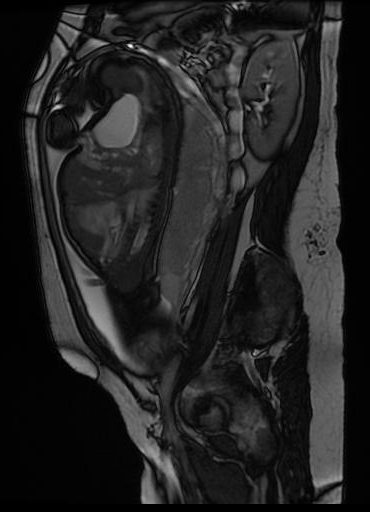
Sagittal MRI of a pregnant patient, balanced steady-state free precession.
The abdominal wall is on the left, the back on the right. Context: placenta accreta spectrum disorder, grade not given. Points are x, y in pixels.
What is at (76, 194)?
Fetal trunk.
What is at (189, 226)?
Placenta.
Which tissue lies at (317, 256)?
Subcutaneous fat.
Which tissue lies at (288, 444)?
Gluteal muscle.
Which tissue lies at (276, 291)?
Hip bone.